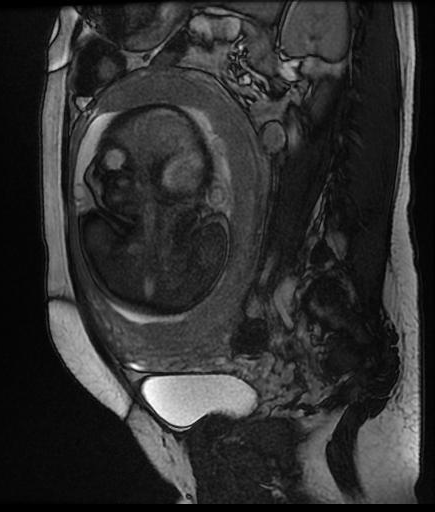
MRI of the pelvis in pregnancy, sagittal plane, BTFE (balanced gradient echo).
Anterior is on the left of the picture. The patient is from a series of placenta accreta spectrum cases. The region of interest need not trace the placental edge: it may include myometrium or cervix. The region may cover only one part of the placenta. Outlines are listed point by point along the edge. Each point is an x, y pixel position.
The placental region of interest is at most about 20% as thick as it is long. It takes up about 8% of the picture's area.
Position of the placental region of interest: outline (147, 67) (207, 73) (249, 119) (269, 168) (258, 258) (227, 356) (220, 367) (194, 373) (144, 371) (126, 363) (120, 354) (132, 331) (186, 319) (221, 281) (230, 254) (236, 204) (226, 144) (198, 105) (148, 102) (94, 112) (90, 102) (102, 88).